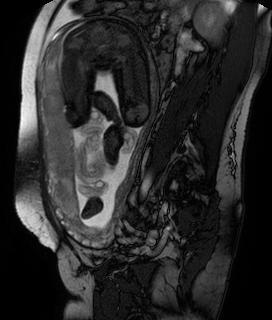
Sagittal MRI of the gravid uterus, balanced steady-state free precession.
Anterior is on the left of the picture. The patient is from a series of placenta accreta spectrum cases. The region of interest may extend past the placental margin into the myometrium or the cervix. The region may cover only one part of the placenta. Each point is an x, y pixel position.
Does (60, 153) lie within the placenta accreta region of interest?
Yes, it is inside.
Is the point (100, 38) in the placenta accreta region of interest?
No, it lies outside the region.
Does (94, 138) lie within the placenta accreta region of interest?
No, it lies outside the region.